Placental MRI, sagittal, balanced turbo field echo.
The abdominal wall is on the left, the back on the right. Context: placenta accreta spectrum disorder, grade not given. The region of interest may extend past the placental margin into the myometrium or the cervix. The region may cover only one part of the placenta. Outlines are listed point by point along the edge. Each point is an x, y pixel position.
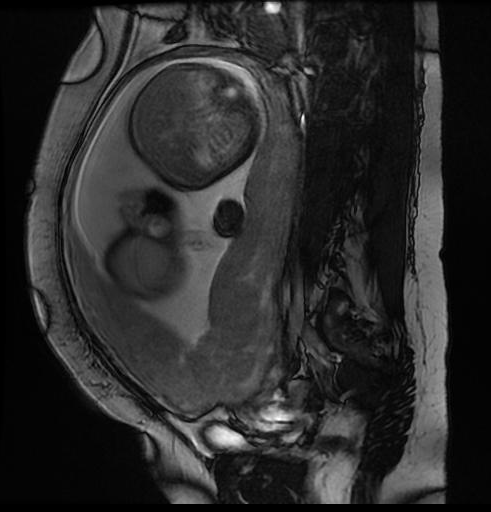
- The placental region of interest spans about 70% of the picture's height.
- It takes up about 12% of the picture's area.
Placental region of interest: outline (264, 68) (290, 93) (298, 136) (278, 305) (282, 373) (256, 410) (221, 405) (191, 418) (171, 414) (108, 356) (80, 315) (64, 268) (62, 231) (70, 213) (96, 271) (192, 345) (210, 322) (214, 273) (248, 219) (246, 185) (270, 120).